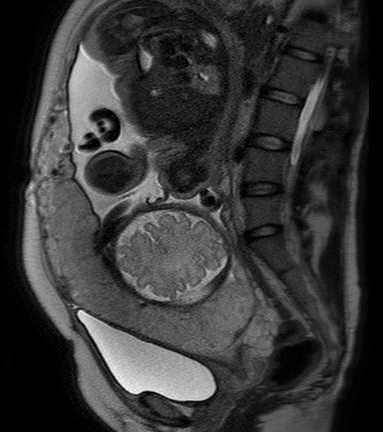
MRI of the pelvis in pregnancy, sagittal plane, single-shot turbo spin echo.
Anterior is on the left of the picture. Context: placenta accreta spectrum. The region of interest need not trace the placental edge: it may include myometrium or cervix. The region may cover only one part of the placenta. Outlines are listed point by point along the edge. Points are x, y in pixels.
Position of the placenta accreta region of interest: outline (68, 147) (73, 180) (88, 196) (100, 229) (99, 257) (133, 302) (172, 311) (205, 302) (231, 275) (233, 244) (258, 295) (280, 319) (273, 352) (255, 352) (264, 369) (254, 382) (228, 384) (208, 363) (127, 332) (58, 288) (41, 237) (41, 200).
The region fills about 10% of the picture.